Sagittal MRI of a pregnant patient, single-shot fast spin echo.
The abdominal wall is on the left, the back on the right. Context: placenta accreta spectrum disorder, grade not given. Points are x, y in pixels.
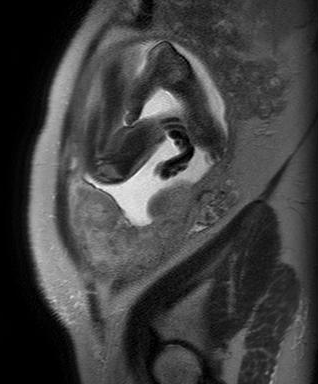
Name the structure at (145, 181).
Amniotic fluid.
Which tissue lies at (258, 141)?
Iliopsoas muscle.
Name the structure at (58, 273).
Subcutaneous fat.
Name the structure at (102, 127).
Fetal limb.
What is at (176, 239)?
Placenta.